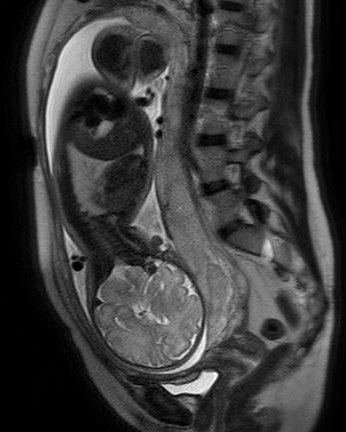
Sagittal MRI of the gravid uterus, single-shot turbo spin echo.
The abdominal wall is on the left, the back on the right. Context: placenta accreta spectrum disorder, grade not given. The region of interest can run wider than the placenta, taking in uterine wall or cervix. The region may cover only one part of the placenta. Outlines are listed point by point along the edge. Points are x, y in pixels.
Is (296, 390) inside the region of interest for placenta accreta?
No.
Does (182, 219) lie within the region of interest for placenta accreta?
Yes, it is inside.
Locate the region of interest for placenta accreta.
Region of interest for placenta accreta: outline (131, 5) (151, 5) (184, 28) (188, 62) (180, 152) (212, 237) (247, 280) (242, 318) (264, 350) (259, 362) (245, 370) (207, 362) (210, 320) (204, 294) (165, 226) (158, 195) (158, 145) (171, 48) (165, 36) (135, 24) (119, 9).